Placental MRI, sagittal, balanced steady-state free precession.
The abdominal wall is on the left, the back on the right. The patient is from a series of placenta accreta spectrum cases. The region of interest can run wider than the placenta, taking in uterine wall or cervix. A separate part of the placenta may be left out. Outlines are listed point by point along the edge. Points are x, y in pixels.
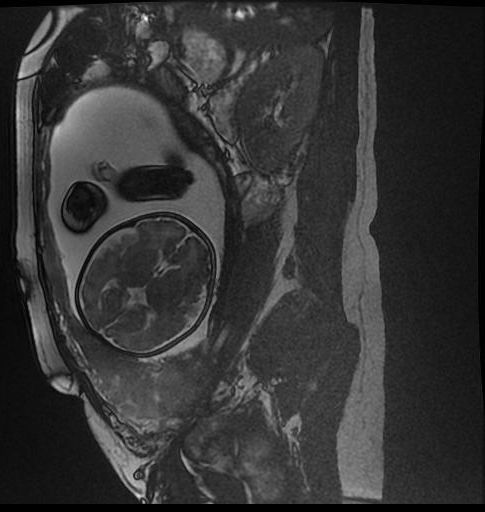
Placenta accreta region of interest: outline (42, 222) (49, 223) (70, 313) (93, 337) (147, 362) (189, 352) (203, 340) (212, 349) (218, 364) (209, 388) (176, 430) (138, 433) (92, 389) (68, 347) (48, 285).
Measurements: The region spans about 40% of the picture's height. At its thickest the region measures about 30% of its long extent.